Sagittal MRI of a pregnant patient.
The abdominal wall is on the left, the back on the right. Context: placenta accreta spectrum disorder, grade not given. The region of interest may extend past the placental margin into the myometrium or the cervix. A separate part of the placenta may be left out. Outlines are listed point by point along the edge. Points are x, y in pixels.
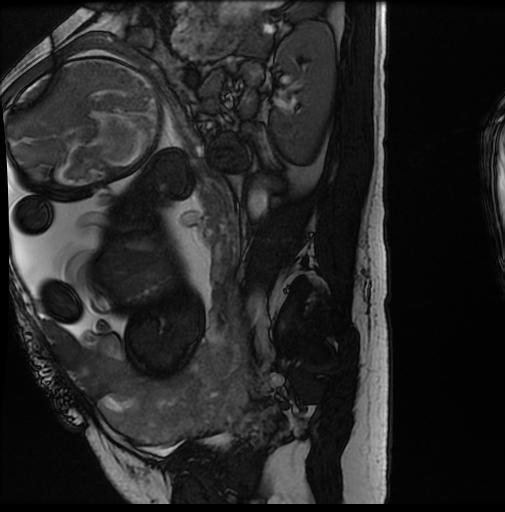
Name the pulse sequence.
BTFE (balanced gradient echo).
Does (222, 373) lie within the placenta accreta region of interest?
Yes, it lies within the region.
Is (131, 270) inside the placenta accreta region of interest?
No, it is outside.
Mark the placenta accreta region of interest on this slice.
Placenta accreta region of interest: outline 211,180 235,197 241,302 251,372 248,425 163,447 130,442 106,422 97,401 68,377 52,351 44,325 55,322 87,347 120,358 146,379 173,379 186,369 198,358 209,330 210,238 204,199.